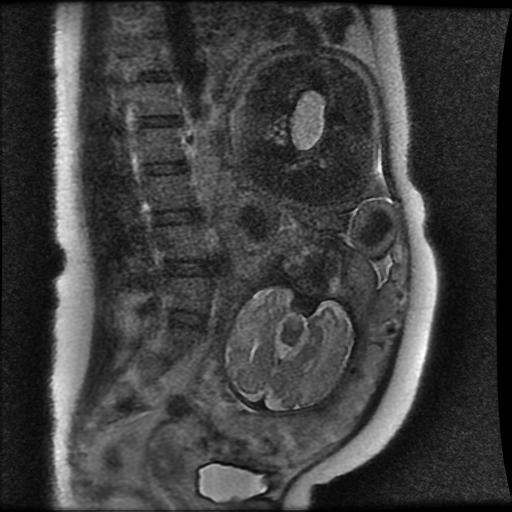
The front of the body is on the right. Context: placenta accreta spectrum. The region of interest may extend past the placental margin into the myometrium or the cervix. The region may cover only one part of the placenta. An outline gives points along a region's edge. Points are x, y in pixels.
Sagittal MRI of the gravid uterus, single-shot turbo spin echo (ssh-TSE).
Placenta accreta region of interest: outline 404,241 390,277 376,290 367,340 338,406 311,416 249,414 229,393 213,349 200,368 197,400 190,414 171,428 156,430 153,456 172,466 218,461 264,471 291,467 338,441 379,385 398,345 406,310.
From top to bottom the region covers roughly 45% of the picture. It fills about 6% of the picture.